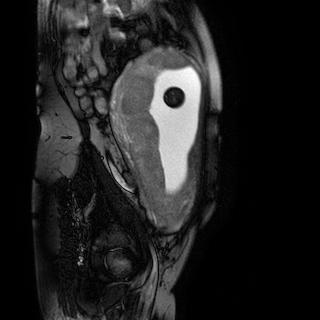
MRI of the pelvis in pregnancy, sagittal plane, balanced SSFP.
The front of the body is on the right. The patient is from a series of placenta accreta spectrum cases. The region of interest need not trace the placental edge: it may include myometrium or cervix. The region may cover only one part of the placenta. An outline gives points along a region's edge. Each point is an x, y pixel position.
- The region of interest for placenta accreta fills about 7% of the picture.
Region of interest for placenta accreta: outline 170,47 155,47 126,65 115,85 109,111 112,132 134,177 140,206 146,208 150,221 162,234 180,230 193,203 196,182 193,169 190,180 177,195 163,192 158,135 148,108 157,71 188,61.